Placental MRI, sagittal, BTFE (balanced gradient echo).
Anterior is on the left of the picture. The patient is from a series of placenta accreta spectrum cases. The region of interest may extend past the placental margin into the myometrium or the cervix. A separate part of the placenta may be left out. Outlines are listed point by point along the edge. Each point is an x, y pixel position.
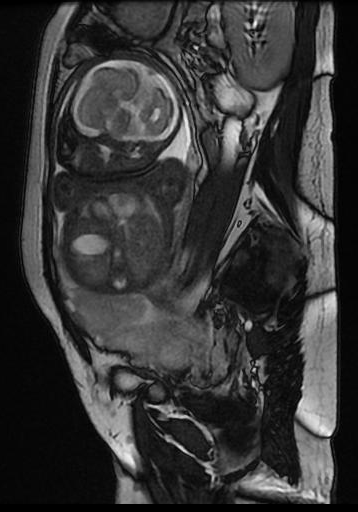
{"placenta accreta region of interest": "outline 191,186 172,278 173,303 191,321 184,363 179,367 149,366 134,362 125,352 102,349 80,328 67,305 54,263 53,227 62,263 75,285 107,296 139,294 157,281 171,257 175,213"}
The region fills about 5% of the picture. It spans about 35% of the picture's height.